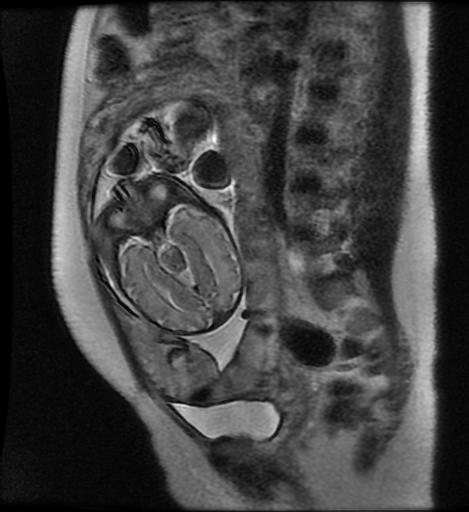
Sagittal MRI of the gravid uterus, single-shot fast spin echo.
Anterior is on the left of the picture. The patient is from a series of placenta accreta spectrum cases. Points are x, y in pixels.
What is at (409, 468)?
Subcutaneous fat.
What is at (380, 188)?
Paraspinal muscle.
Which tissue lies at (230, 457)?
Pubic bone.
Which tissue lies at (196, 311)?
Fetal brain.
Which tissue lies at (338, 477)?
Gluteal muscle.